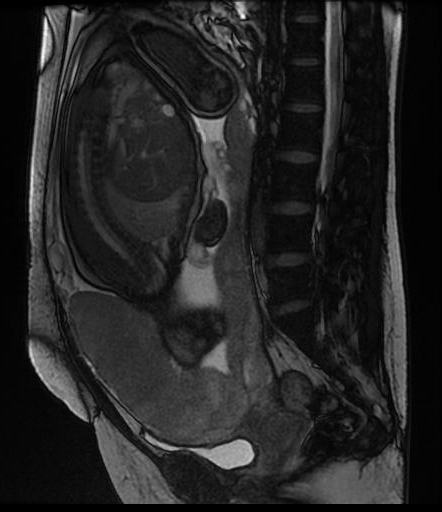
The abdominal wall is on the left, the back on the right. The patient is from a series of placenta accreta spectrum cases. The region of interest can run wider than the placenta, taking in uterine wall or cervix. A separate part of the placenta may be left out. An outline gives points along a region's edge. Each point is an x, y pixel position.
Placental MRI, sagittal, balanced steady-state free precession.
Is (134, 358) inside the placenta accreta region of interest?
Yes.
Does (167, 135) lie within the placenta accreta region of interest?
No, it is outside.
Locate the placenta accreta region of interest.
Placenta accreta region of interest: outline 238,107 255,146 246,223 267,345 284,400 307,422 280,456 233,438 207,447 155,437 86,362 69,311 69,297 80,292 113,298 152,322 170,361 188,374 204,367 228,374 216,261 233,216 224,122.